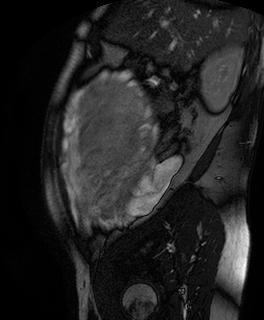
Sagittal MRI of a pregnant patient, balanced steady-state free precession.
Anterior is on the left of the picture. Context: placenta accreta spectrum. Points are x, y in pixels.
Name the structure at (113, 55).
Maternal bowel.
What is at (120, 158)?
Placenta.
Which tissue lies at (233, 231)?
Subcutaneous fat.
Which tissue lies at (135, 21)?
Maternal liver.
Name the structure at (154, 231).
Iliopsoas muscle.